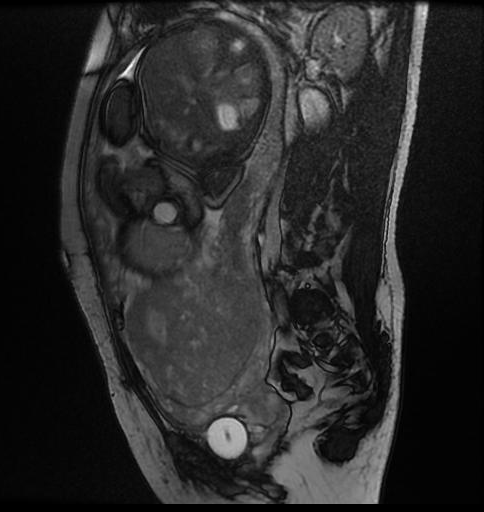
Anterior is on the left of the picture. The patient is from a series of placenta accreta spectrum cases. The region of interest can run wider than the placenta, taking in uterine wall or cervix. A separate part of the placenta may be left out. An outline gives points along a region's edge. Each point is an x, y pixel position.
MRI of the pelvis in pregnancy, sagittal plane, balanced steady-state free precession.
The region of interest for placenta accreta fills about 10% of the picture.
Position of the region of interest for placenta accreta: outline 262,167 270,188 255,241 274,319 265,374 288,404 284,431 273,437 229,413 196,432 175,428 141,378 125,341 123,311 130,294 205,262 236,188.